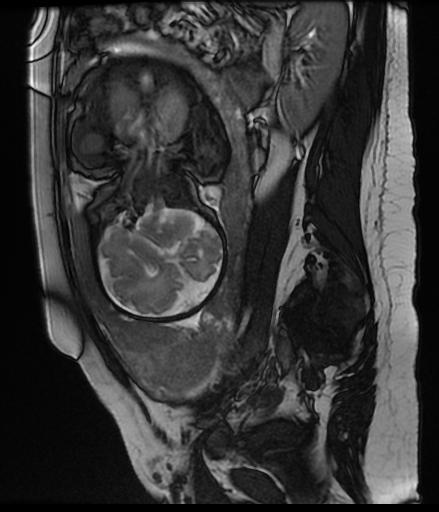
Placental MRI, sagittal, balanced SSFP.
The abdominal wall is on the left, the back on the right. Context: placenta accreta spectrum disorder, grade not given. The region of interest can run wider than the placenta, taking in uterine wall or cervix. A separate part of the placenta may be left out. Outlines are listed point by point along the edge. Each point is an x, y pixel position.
Placenta accreta region of interest: outline (173, 39) (220, 78) (242, 112) (249, 206) (232, 336) (217, 378) (199, 394) (168, 402) (142, 391) (107, 347) (78, 283) (68, 232) (77, 219) (100, 296) (120, 316) (129, 322) (199, 333) (207, 309) (229, 275) (231, 244) (222, 216) (222, 184) (232, 165) (234, 146) (207, 86) (184, 62).
- From top to bottom the region covers roughly 70% of the picture.